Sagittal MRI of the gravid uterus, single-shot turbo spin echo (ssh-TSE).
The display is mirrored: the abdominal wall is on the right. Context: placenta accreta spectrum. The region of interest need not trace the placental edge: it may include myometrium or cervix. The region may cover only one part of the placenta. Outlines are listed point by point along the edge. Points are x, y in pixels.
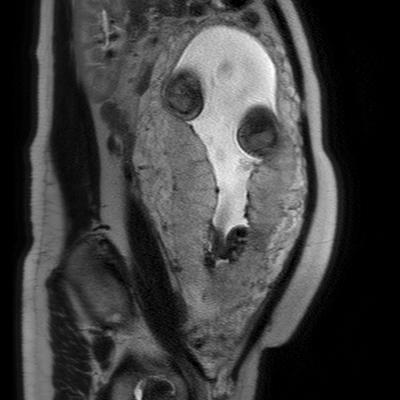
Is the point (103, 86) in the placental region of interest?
No, it lies outside the region.
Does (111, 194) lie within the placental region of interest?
No.
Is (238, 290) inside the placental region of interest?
Yes, it lies within the region.
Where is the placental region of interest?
Placental region of interest: outline (145, 110) (140, 114) (132, 170) (190, 316) (188, 346) (208, 359) (231, 349) (253, 323) (294, 247) (308, 201) (308, 164) (300, 142) (286, 132) (251, 179) (249, 214) (255, 235) (241, 256) (210, 271) (203, 245) (216, 200) (205, 151) (178, 117).